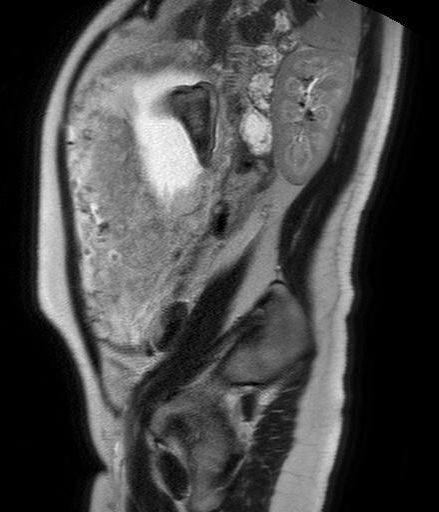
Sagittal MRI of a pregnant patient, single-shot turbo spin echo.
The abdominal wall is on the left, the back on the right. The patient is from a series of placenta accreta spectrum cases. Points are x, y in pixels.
{"amniotic fluid": "(167, 152)", "placenta": "(126, 173)", "subcutaneous fat": "(328, 293)", "iliopsoas muscle": "(192, 341)", "hip bone": "(206, 432)", "femoral head": "(176, 477)"}